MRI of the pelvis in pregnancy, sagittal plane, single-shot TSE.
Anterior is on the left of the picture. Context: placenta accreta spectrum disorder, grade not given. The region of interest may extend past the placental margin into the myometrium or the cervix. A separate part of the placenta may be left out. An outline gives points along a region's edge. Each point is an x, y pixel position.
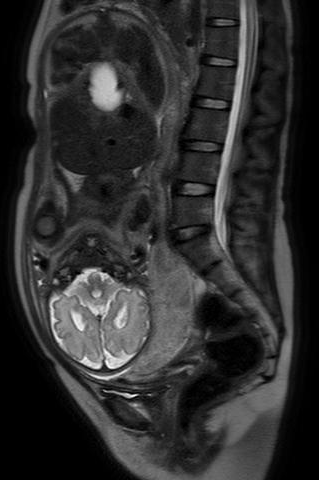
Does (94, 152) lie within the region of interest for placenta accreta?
No, it is outside.
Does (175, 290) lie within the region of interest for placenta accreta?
Yes.
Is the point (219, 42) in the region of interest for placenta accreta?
No, it lies outside the region.
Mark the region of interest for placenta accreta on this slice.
Region of interest for placenta accreta: outline 166,41 179,68 180,108 171,156 161,180 163,244 192,271 203,292 192,314 192,342 199,343 197,366 177,380 145,386 119,380 138,369 155,324 150,243 155,227 153,169 169,88.